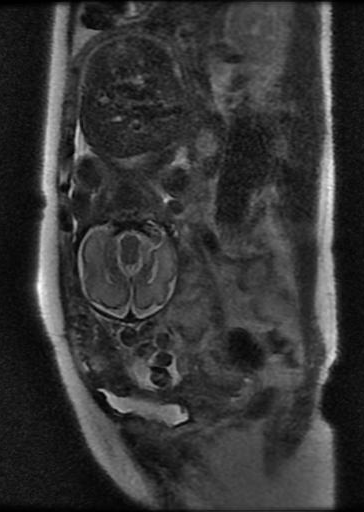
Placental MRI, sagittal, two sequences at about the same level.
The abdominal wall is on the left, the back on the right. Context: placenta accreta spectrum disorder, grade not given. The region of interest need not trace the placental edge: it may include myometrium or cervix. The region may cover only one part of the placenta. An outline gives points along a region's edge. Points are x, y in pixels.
Image 1, single-shot turbo spin echo (ssh-TSE): placental region of interest, outline 191,232 203,248 220,302 222,353 241,371 237,390 222,408 206,409 146,401 98,388 79,352 65,298 69,240 75,241 77,279 88,304 99,315 128,371 147,390 168,394 178,389 183,378 168,309 181,283 184,245.
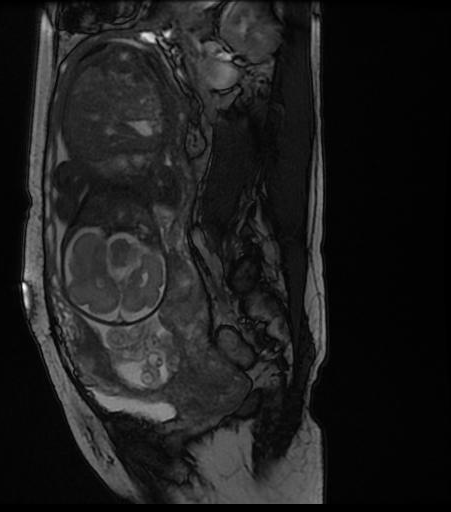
Image 2, balanced turbo field echo: region of interest, outline 182,203 185,243 207,301 211,328 220,351 241,372 245,388 231,406 217,411 105,394 76,373 57,347 54,332 46,280 47,218 59,287 107,354 116,374 146,391 167,381 168,357 174,351 172,330 159,319 168,287 168,249.